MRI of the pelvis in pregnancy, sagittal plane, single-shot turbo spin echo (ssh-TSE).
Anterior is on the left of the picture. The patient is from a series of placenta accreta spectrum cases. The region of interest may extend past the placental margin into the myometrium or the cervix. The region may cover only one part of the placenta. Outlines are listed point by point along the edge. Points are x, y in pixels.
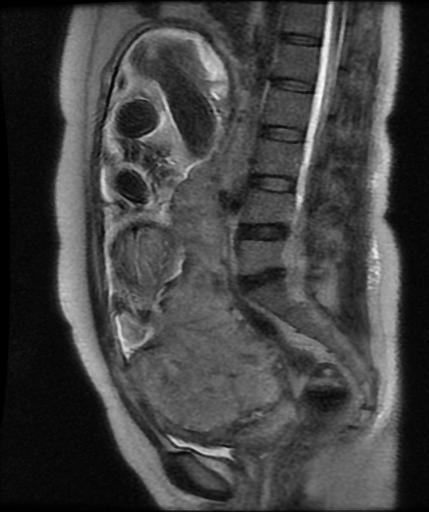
Measurements: From top to bottom the placental region of interest covers roughly 55% of the picture. It takes up about 11% of the picture's area.
Placental region of interest: outline (214, 156) (216, 186) (226, 198) (220, 203) (231, 220) (227, 245) (235, 295) (277, 361) (294, 405) (285, 433) (264, 449) (207, 447) (161, 431) (128, 384) (126, 359) (156, 333) (165, 294) (189, 261) (175, 206).